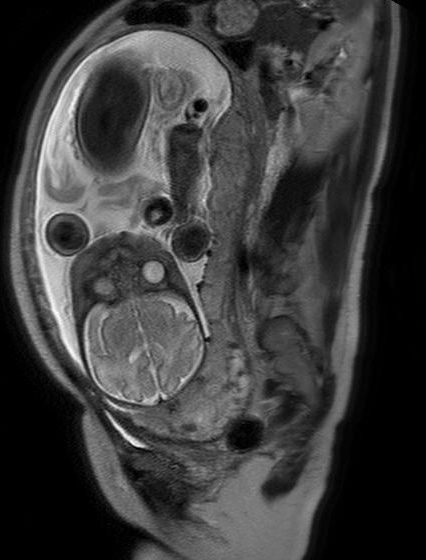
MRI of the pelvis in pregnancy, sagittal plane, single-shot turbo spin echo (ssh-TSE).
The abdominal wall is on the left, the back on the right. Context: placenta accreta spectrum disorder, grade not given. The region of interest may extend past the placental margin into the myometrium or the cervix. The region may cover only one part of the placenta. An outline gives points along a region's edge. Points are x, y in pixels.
Placental region of interest: outline 234,109 251,122 263,164 243,218 232,294 249,369 248,395 224,434 217,439 229,454 229,464 214,469 166,453 130,430 113,413 130,417 166,409 205,378 214,354 212,319 205,298 215,231 210,206 214,190 213,155 223,121.
From top to bottom the region covers roughly 65% of the picture.